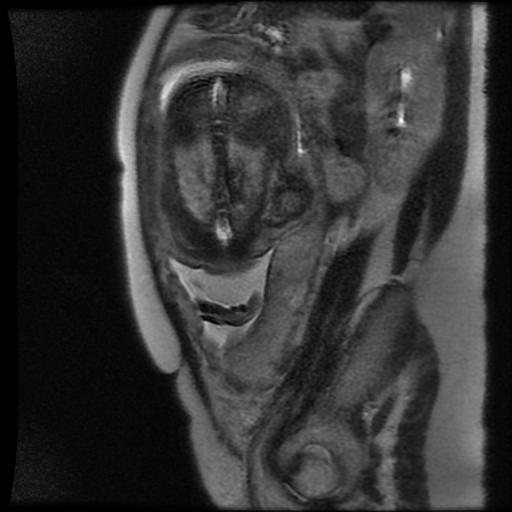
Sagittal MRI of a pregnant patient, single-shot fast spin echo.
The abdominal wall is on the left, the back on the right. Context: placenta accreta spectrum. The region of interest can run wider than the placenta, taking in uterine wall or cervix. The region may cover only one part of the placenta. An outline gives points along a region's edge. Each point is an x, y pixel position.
From top to bottom the region of interest for placenta accreta covers roughly 45% of the picture.
Position of the region of interest for placenta accreta: outline (313, 157) (327, 187) (327, 222) (317, 287) (296, 347) (282, 370) (259, 386) (235, 384) (203, 355) (169, 298) (162, 273) (167, 263) (197, 313) (203, 337) (223, 352) (234, 349) (260, 319) (279, 240) (312, 222) (316, 207).